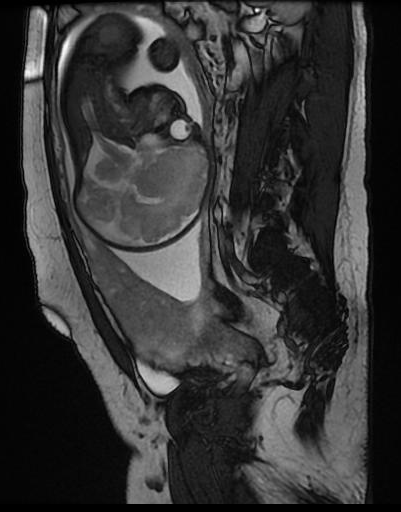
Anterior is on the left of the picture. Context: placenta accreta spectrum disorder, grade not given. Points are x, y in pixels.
Placental MRI, sagittal, BTFE (balanced gradient echo).
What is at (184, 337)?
Placenta.
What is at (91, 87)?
Fetal trunk.
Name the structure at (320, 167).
Paraspinal muscle.
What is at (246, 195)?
Iliopsoas muscle.
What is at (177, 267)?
Amniotic fluid.